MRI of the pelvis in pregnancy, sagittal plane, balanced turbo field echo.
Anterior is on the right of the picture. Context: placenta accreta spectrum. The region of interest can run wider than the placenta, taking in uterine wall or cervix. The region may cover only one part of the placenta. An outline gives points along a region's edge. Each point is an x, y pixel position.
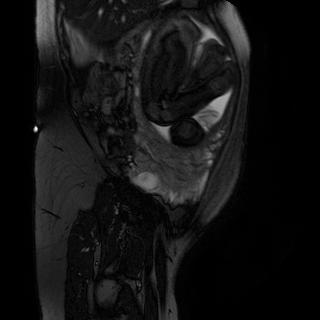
- The placenta accreta region of interest spans about 30% of the picture's height.
Placenta accreta region of interest: outline (134, 101) (139, 125) (134, 173) (145, 168) (154, 171) (161, 181) (162, 193) (168, 200) (181, 202) (188, 199) (205, 181) (219, 145) (223, 121) (215, 126) (195, 150) (186, 151) (165, 141) (140, 116).